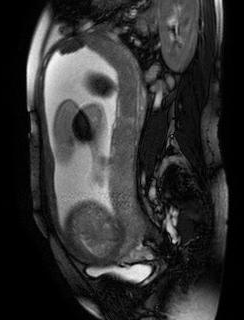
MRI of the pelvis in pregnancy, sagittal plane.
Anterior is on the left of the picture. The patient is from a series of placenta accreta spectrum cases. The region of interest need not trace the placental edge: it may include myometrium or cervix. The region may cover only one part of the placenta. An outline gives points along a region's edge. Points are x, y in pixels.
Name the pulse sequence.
Balanced turbo field echo.
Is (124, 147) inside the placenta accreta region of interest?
Yes, it is inside.
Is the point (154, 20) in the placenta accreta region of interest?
No, it lies outside the region.
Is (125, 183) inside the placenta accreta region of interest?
Yes.
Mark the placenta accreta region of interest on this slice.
Placenta accreta region of interest: outline 99,29 111,31 120,38 136,58 146,83 145,114 137,148 137,189 148,216 139,246 128,255 109,263 124,247 126,232 123,221 114,208 109,185 111,141 119,99 118,74 114,66 86,39 88,31.